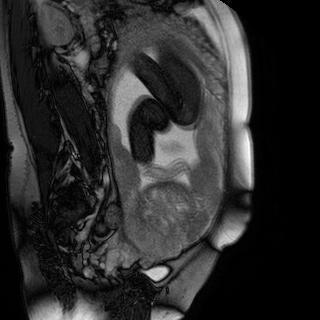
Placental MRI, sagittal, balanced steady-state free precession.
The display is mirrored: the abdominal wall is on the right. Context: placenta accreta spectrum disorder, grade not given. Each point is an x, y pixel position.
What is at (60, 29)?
Maternal kidney.
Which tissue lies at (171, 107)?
Fetal limb.
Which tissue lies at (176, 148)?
Amniotic fluid.